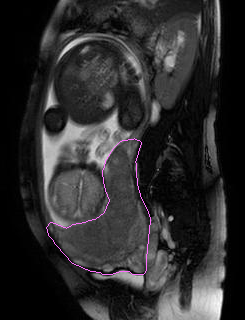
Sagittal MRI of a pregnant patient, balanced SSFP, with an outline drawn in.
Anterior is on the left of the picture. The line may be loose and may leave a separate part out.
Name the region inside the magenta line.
The placental region of interest. From top to bottom the region covers roughly 40% of the picture.